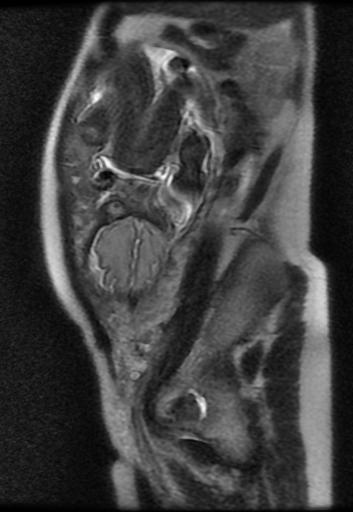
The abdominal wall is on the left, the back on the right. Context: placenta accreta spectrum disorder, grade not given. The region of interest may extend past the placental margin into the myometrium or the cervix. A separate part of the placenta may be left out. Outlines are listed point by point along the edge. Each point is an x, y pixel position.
Sagittal MRI of a pregnant patient, single-shot TSE.
Placental region of interest: outline (186, 234) (186, 248) (173, 279) (175, 304) (144, 357) (127, 355) (111, 342) (90, 293) (115, 303) (134, 303) (167, 268) (177, 241).
The region fills about 2% of the picture. From top to bottom the region covers roughly 25% of the picture.